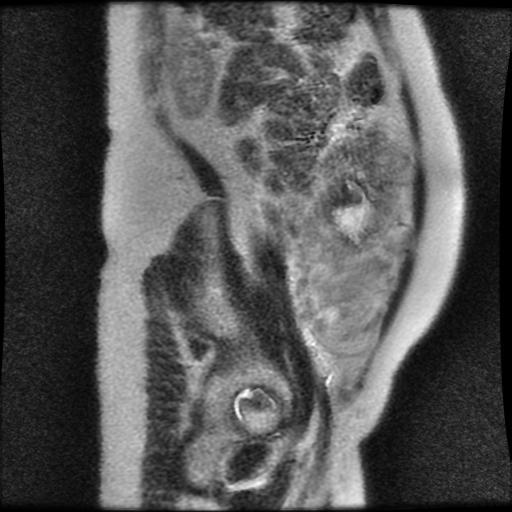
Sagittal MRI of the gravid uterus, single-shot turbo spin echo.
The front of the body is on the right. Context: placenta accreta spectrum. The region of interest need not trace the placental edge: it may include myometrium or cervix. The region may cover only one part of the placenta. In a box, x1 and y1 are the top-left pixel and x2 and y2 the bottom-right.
- The placenta accreta region of interest takes up about 6% of the picture's area.
Position of the placenta accreta region of interest: box x1=291 y1=137 x2=415 y2=334.